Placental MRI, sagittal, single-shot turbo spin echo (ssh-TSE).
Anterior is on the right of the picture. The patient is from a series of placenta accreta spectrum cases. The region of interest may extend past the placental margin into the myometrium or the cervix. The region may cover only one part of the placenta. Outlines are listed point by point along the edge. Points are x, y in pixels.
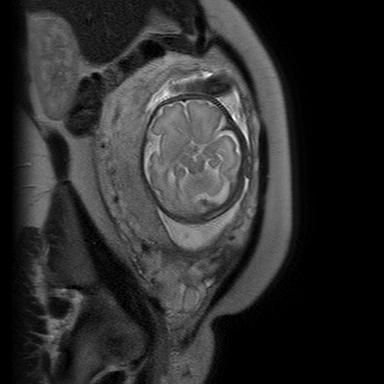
Position of the placenta accreta region of interest: outline 181,54 162,55 147,63 108,96 92,155 101,195 135,265 156,291 196,310 220,277 221,259 208,249 185,252 169,242 138,169 138,136 149,93 169,74 196,68 194,58.
From top to bottom the region covers roughly 65% of the picture. It fills about 8% of the picture.